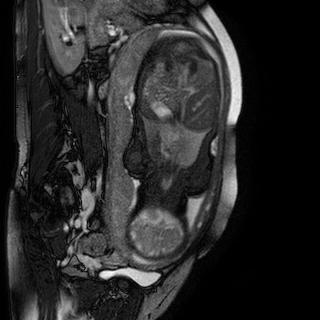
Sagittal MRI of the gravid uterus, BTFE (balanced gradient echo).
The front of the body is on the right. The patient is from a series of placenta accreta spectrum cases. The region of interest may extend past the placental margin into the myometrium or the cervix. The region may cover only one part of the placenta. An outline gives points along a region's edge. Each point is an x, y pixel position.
Placental region of interest: outline 154,25 148,25 127,37 122,50 113,61 110,73 107,111 109,166 103,221 108,248 122,263 130,261 130,254 123,243 123,225 126,209 132,198 130,178 122,167 120,155 130,135 130,117 123,96 140,57 154,35.
- The region spans about 75% of the picture's height.